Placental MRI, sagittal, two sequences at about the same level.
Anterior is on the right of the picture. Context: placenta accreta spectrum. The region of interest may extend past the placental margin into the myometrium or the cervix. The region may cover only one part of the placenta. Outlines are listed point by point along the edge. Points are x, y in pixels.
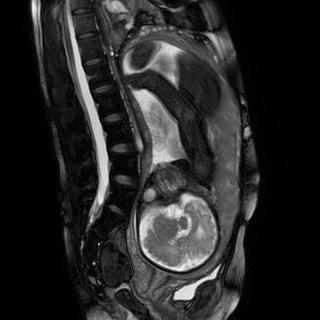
Image 1, balanced steady-state free precession: placenta accreta region of interest, outline 222,76 222,99 211,119 211,132 217,154 216,194 222,221 222,241 213,259 197,271 164,274 139,258 134,280 138,290 148,299 159,300 182,285 210,274 222,255 233,225 239,194 240,115 236,97.
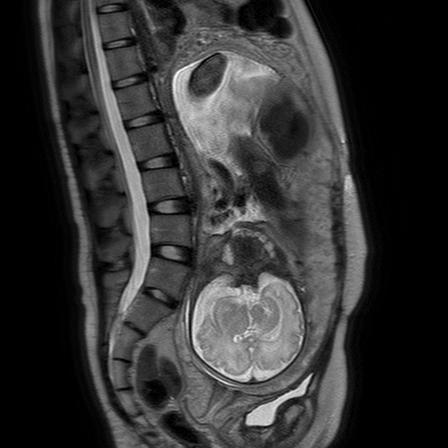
Image 2, single-shot turbo spin echo: region of interest, outline 316,110 315,146 312,150 305,185 310,278 308,341 283,377 261,386 238,386 218,382 184,361 186,364 184,403 205,424 232,414 296,382 321,345 340,283 340,260 337,174 333,144.